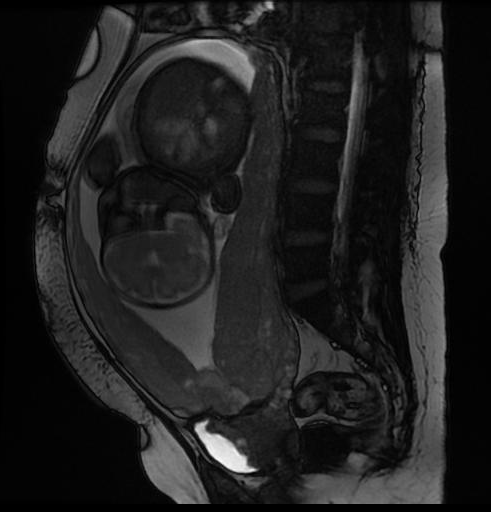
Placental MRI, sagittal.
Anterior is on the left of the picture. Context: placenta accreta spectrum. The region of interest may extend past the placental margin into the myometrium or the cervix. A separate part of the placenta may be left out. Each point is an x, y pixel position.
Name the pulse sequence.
BTFE (balanced gradient echo).
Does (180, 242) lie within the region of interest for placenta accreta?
No.
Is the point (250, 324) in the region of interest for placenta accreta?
Yes.
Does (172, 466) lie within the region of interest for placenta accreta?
No, it lies outside the region.